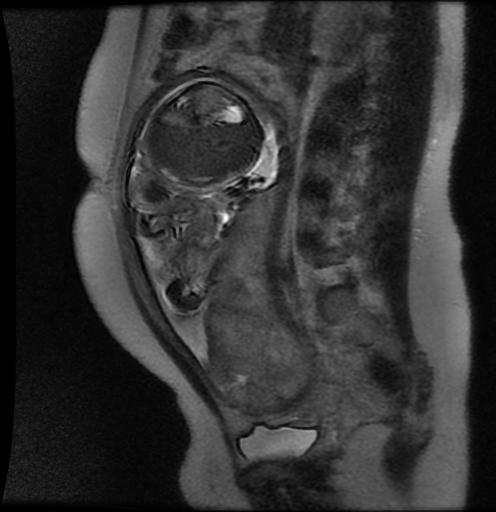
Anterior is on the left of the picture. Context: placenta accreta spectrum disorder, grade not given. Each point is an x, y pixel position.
MRI of the pelvis in pregnancy, sagittal plane, single-shot fast spin echo.
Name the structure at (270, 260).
Placenta.
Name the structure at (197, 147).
Fetal trunk.
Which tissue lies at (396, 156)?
Paraspinal muscle.
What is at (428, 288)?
Subcutaneous fat.
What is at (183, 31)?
Maternal bowel.